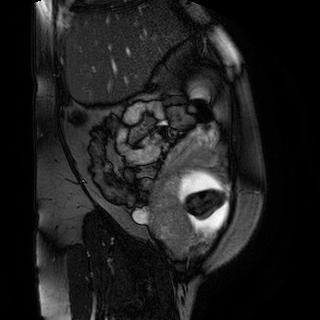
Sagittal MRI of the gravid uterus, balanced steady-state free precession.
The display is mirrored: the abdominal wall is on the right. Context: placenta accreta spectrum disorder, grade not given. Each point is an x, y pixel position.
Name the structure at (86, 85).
Maternal liver.
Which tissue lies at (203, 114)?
Maternal bowel.
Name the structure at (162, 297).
Hip or thigh muscle.